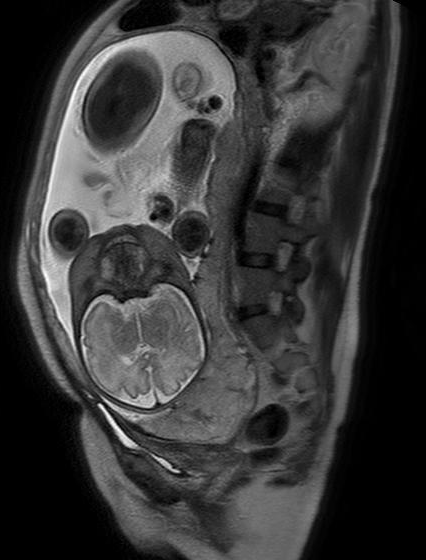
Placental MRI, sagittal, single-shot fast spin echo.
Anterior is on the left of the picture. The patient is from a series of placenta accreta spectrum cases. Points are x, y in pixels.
Position of the umbilical cord: (117, 183).
Position of the maternal vertebral body: (253, 244).
Position of the fetal brain: (166, 325) and (108, 368).
Position of the rectum or sigmoid colon: (267, 427).
Position of the pubic bone: (160, 496).